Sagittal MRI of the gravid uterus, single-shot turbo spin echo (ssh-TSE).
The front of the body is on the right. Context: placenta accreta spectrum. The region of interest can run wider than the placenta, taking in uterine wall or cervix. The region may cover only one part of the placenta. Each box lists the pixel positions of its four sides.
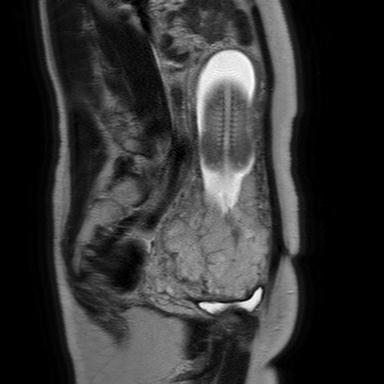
From top to bottom the placenta accreta region of interest covers roughly 35% of the picture. It fills about 8% of the picture.
{"placenta accreta region of interest": "box left=148, top=171, right=269, bottom=302"}